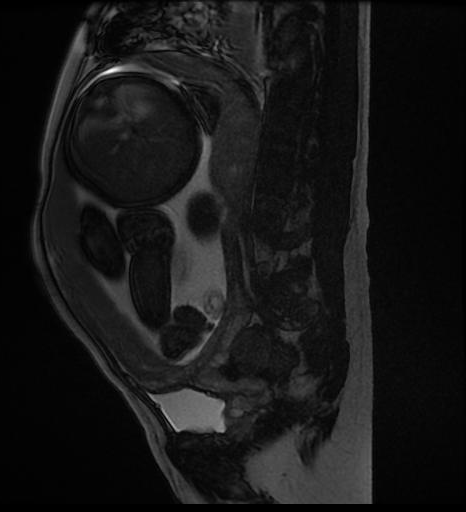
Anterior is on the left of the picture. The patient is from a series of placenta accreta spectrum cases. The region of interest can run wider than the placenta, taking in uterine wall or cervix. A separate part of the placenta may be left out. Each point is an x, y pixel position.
Placental MRI, sagittal, balanced SSFP.
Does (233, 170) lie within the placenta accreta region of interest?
Yes, it lies within the region.
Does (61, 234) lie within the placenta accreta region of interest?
Yes.
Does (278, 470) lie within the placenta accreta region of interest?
No, it lies outside the region.